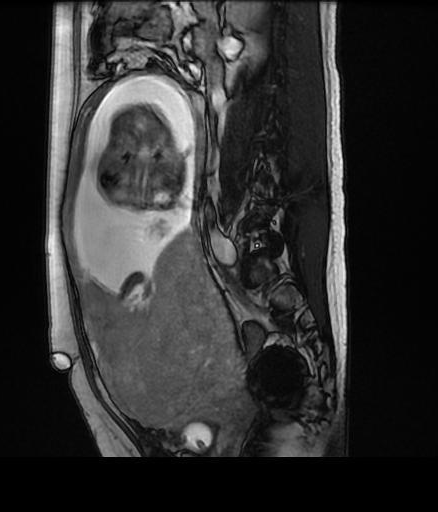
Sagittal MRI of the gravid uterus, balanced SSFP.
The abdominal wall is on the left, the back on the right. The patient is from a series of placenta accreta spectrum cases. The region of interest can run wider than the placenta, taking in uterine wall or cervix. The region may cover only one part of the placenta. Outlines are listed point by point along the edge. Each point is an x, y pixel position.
At its thickest the region of interest for placenta accreta measures about 55% of its long extent. It takes up about 10% of the picture's area.
{"region of interest for placenta accreta": "outline 195,225 241,349 253,409 246,428 227,434 205,420 177,431 151,428 121,412 99,376 79,306 84,274 125,305 146,310 159,265"}